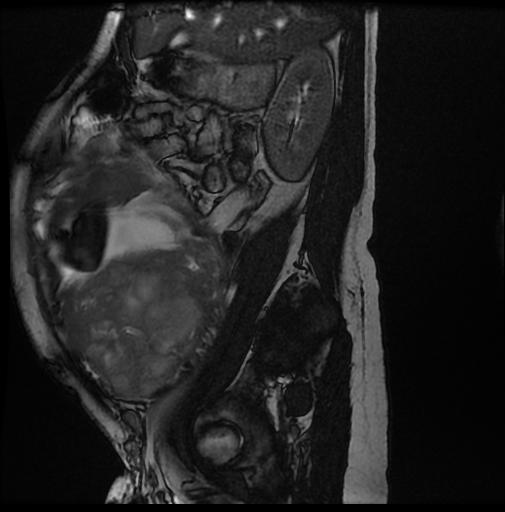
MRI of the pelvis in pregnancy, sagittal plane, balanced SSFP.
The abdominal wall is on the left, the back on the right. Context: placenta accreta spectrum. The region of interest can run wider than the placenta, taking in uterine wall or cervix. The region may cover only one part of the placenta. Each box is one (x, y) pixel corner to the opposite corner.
- The placental region of interest takes up about 7% of the picture's area.
- It is at most about 70% as thick as it is long.
Placental region of interest: box (50, 237) to (222, 402).